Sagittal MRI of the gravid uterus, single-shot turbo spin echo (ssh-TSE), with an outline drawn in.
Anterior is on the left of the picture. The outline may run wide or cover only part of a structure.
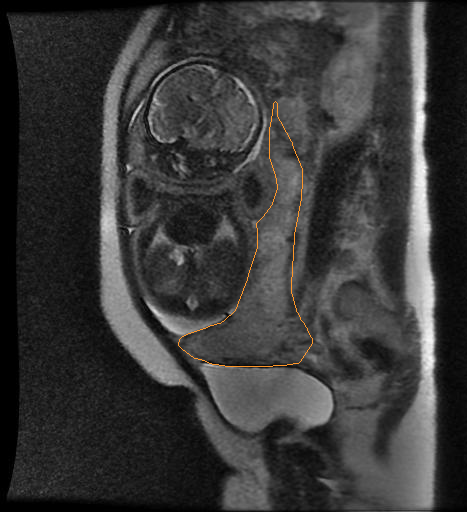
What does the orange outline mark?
The placenta accreta region of interest. It is at most about 25% as thick as it is long. It fills about 5% of the picture.